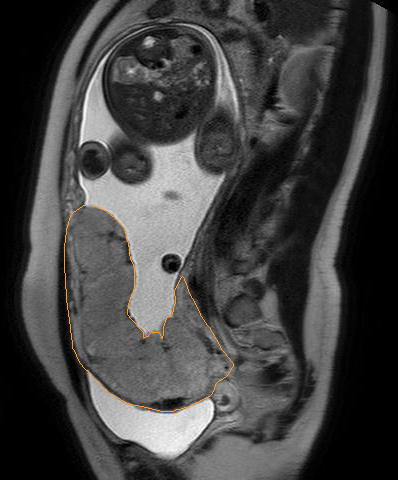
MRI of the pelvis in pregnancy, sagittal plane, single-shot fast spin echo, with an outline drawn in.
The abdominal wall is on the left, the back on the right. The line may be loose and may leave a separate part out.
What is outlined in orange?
The region of interest for placenta accreta. From top to bottom the region covers roughly 40% of the picture. It fills about 9% of the picture.